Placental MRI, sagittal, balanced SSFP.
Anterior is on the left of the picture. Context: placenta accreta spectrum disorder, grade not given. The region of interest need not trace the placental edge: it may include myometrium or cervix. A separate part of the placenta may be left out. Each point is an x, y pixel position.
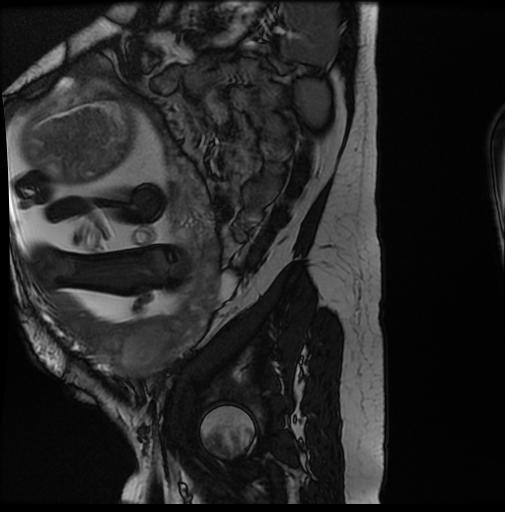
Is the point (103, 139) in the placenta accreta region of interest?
No.
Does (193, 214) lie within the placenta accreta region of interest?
Yes, it lies within the region.